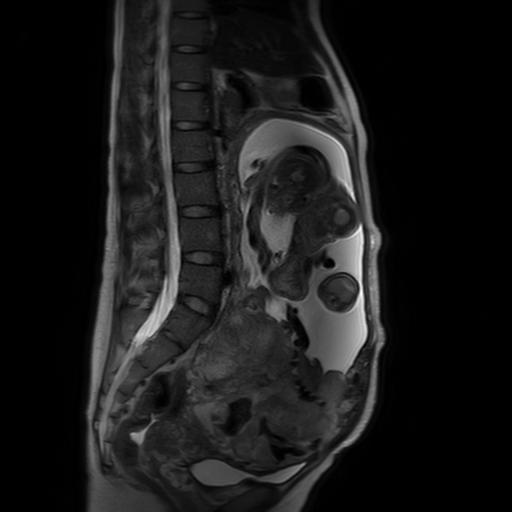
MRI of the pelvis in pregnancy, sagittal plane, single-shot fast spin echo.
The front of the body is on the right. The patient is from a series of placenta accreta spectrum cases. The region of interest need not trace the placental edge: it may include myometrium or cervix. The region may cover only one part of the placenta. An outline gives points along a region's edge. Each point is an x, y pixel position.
Position of the placental region of interest: outline (234, 285) (218, 329) (192, 367) (182, 410) (146, 437) (155, 475) (205, 458) (224, 457) (250, 470) (304, 461) (331, 444) (356, 413) (358, 369) (321, 376) (318, 359) (301, 350) (262, 299).
Measurements: The region spans about 35% of the picture's height. It takes up about 9% of the picture's area.